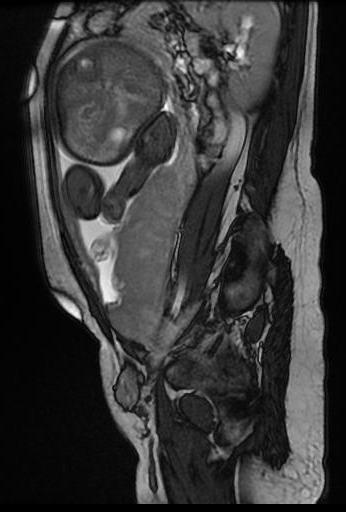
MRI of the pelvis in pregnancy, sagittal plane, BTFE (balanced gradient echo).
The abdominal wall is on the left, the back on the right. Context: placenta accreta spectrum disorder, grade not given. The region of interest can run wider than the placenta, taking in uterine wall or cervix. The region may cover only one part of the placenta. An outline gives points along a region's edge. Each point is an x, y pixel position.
- The region of interest for placenta accreta spans about 40% of the picture's height.
- It takes up about 5% of the picture's area.
Position of the region of interest for placenta accreta: outline 186,141 197,178 177,226 161,317 150,340 135,342 118,334 106,316 107,306 121,299 121,227 157,171 180,161.